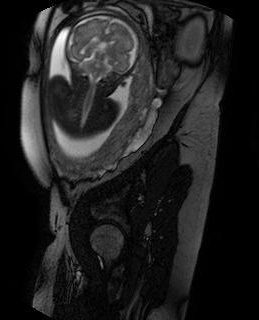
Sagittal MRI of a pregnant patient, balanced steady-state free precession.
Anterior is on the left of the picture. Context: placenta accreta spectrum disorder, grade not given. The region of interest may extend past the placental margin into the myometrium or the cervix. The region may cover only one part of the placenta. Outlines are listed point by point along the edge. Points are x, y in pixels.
Position of the placental region of interest: outline 145,37 152,77 144,123 125,146 114,169 105,170 99,177 79,182 74,188 57,170 52,157 50,137 62,154 70,158 89,158 102,147 128,110 130,90.
The region spans about 45% of the picture's height.